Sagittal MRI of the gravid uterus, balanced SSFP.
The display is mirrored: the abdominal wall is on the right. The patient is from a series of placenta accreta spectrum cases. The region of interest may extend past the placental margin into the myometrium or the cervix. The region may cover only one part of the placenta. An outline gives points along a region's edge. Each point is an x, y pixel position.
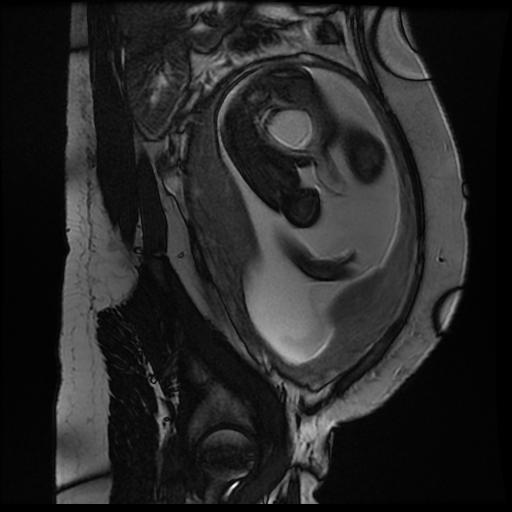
Position of the region of interest for placenta accreta: outline 199,110 189,136 186,188 193,233 212,283 234,330 256,361 320,390 371,351 407,293 416,254 416,218 409,190 406,188 390,260 345,287 333,310 327,345 313,361 286,363 250,323 242,284 245,265 255,250 253,235 216,151 209,117.
Measurements: From top to bottom the region covers roughly 55% of the picture.